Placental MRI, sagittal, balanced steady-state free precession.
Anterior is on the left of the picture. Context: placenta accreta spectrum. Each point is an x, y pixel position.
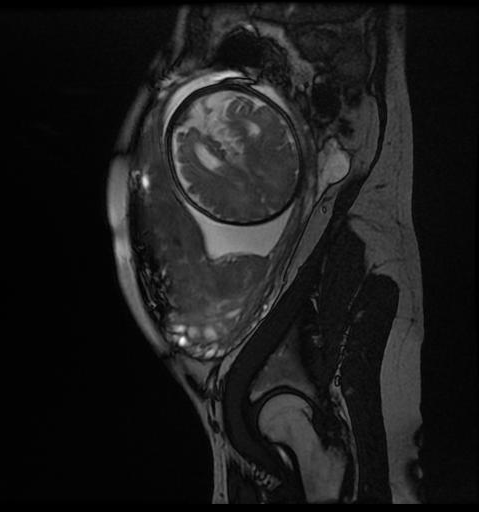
{"maternal bowel": "(238, 51)", "fetal brain": "(209, 116) and (271, 167)", "placenta": "(168, 215) and (201, 318)", "amniotic fluid": "(223, 238)", "gluteal muscle": "(331, 319) and (368, 429)"}